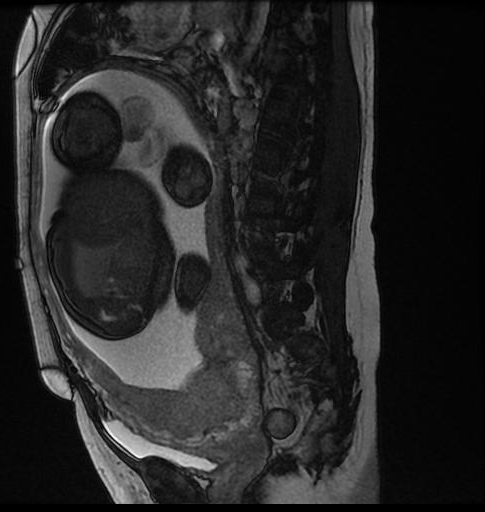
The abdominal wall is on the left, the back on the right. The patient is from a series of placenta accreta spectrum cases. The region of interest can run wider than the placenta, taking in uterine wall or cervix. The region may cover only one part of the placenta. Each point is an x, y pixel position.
Sagittal MRI of a pregnant patient.
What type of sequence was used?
Balanced turbo field echo.
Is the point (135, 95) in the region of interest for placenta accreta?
No, it is outside.
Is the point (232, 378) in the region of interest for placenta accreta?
Yes, it is inside.